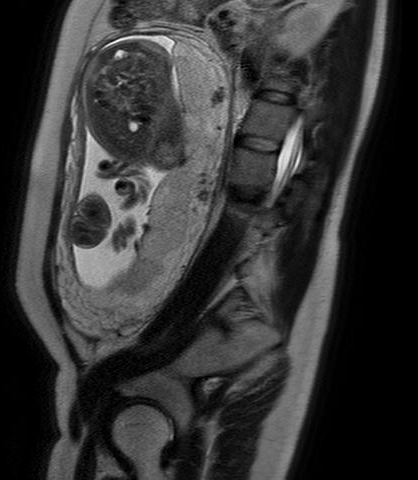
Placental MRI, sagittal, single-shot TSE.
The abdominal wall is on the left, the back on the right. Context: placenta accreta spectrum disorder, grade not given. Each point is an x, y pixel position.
Position of the maternal vertebral body: (253, 168).
Position of the amniotic fluid: (96, 267).
Position of the placenta: (137, 281).
Position of the gluteal muscle: (240, 419).